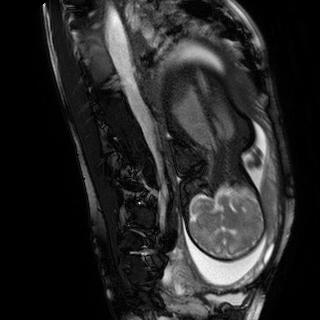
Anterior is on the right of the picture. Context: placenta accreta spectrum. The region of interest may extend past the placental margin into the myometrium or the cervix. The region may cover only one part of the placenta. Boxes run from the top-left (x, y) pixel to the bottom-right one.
MRI of the pelvis in pregnancy, sagittal plane, balanced turbo field echo.
{"placental region of interest": "box (260, 140) to (278, 242)"}
The region spans about 30% of the picture's height. It takes up about 1% of the picture's area.